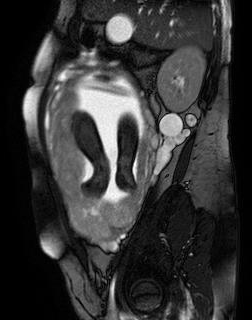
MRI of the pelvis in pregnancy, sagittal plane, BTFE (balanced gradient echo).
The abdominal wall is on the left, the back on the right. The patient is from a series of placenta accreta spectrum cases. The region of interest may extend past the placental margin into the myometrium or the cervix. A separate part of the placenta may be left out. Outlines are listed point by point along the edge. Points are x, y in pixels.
The placental region of interest spans about 50% of the picture's height. It takes up about 8% of the picture's area.
Placental region of interest: outline (65, 88) (71, 88) (76, 95) (70, 128) (72, 142) (82, 155) (83, 173) (78, 180) (81, 196) (101, 204) (127, 198) (137, 186) (144, 137) (142, 106) (158, 130) (156, 160) (138, 214) (122, 232) (107, 239) (91, 240) (73, 231) (49, 158) (44, 130) (46, 107) (51, 96).